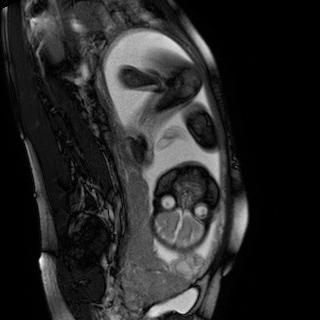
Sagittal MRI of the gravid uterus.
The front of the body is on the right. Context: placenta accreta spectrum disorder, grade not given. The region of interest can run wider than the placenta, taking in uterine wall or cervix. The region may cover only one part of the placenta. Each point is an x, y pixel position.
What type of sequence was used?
Balanced SSFP.
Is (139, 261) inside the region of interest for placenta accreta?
Yes, it lies within the region.
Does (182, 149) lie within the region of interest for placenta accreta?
No.